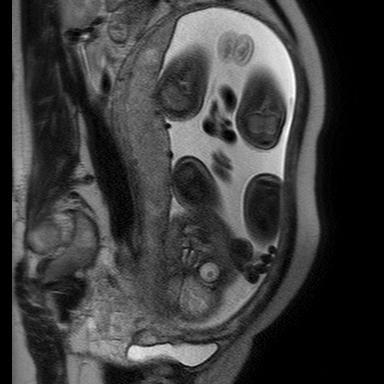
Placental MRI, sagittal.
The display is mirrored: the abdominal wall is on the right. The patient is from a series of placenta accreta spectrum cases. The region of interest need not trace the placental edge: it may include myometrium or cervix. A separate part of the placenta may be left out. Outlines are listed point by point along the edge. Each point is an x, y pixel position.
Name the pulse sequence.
Single-shot TSE.
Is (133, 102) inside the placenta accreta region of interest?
Yes, it lies within the region.
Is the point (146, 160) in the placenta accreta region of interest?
Yes, it lies within the region.
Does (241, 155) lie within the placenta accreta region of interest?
No, it lies outside the region.
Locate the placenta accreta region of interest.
Placenta accreta region of interest: outline 176,9 131,49 120,69 109,114 134,193 134,231 120,249 116,284 142,321 157,325 166,325 160,301 160,252 170,174 166,129 151,100 150,84 167,47.